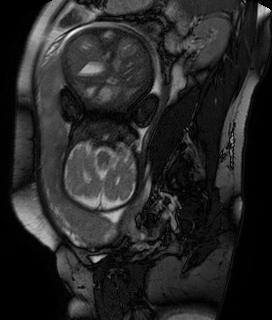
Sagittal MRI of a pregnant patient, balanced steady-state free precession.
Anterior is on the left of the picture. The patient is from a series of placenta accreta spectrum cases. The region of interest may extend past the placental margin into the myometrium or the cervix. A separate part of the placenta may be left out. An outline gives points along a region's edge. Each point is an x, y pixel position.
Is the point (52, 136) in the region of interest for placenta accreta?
Yes, it is inside.
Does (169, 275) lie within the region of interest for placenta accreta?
No, it is outside.
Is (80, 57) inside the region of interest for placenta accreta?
No, it is outside.
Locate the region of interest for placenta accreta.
Region of interest for placenta accreta: outline 61,35 56,100 65,140 60,158 59,185 73,205 106,219 111,224 120,224 121,228 116,244 96,251 76,247 57,229 43,192 38,135 37,66 48,47.